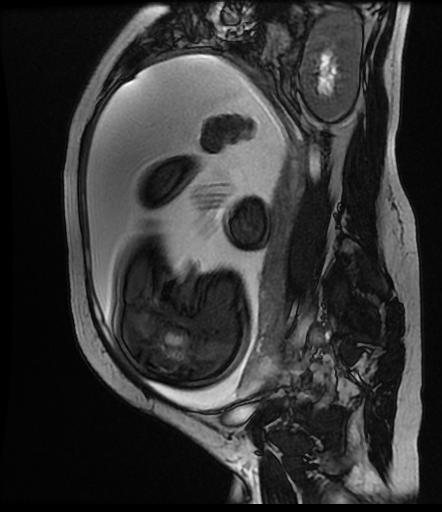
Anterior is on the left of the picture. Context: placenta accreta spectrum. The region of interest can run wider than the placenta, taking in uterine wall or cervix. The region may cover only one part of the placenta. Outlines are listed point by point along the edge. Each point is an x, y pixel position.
Sagittal MRI of the gravid uterus, balanced turbo field echo.
Position of the region of interest for placenta accreta: outline (301, 133) (306, 139) (305, 188) (290, 222) (284, 261) (284, 335) (279, 380) (267, 392) (235, 401) (236, 388) (258, 344) (261, 291) (272, 239) (276, 194) (292, 146).
From top to bottom the region covers roughly 50% of the picture. It fills about 3% of the picture.